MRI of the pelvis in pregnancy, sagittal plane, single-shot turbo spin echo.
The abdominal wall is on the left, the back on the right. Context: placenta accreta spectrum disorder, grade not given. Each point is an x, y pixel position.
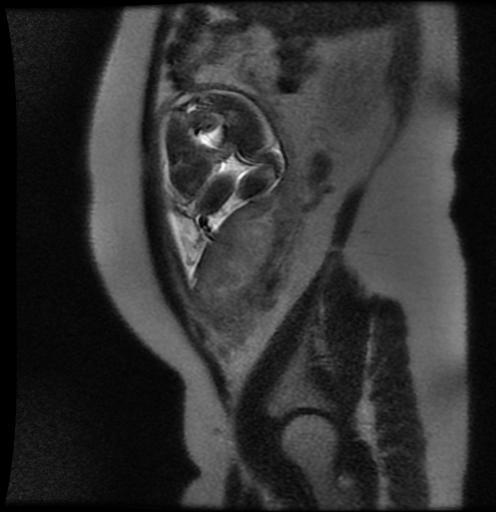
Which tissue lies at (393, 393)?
Gluteal muscle.
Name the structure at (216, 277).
Placenta.
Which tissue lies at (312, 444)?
Femoral head.
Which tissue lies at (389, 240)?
Subcutaneous fat.